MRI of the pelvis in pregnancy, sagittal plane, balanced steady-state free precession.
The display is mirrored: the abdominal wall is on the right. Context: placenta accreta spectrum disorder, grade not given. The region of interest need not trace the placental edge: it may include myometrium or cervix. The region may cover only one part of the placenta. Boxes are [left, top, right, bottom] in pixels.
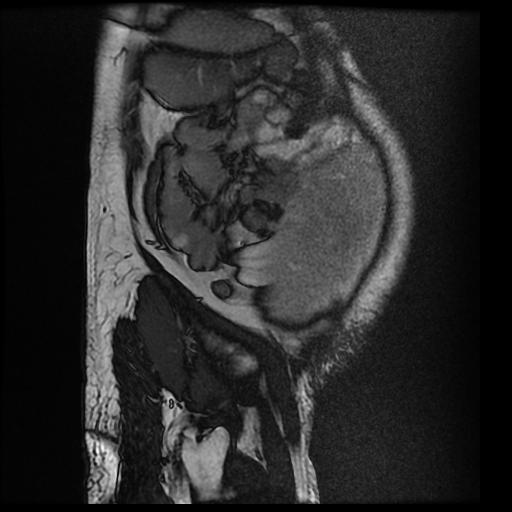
{"region of interest for placenta accreta": "box [262, 145, 379, 319]"}
The region fills about 5% of the picture.